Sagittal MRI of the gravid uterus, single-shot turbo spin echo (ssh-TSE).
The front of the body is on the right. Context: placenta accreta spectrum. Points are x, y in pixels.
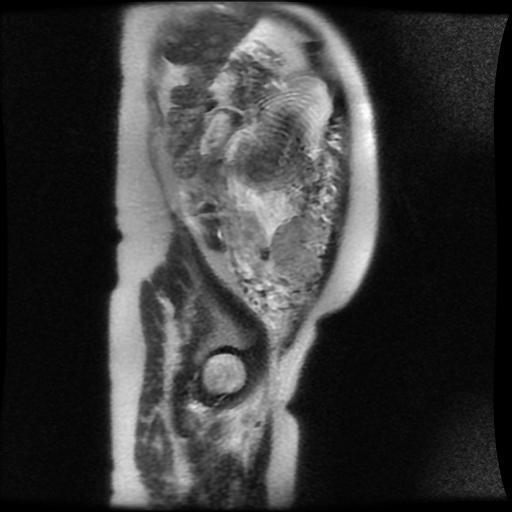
Position of the maternal liver: (195, 45).
Position of the fetal limb: (215, 137).
Position of the subcutaneous fat: (143, 249) and (128, 375).
Position of the placenta: (265, 253).
Position of the hip bone: (249, 326).
Position of the hip or thigh muscle: (218, 475).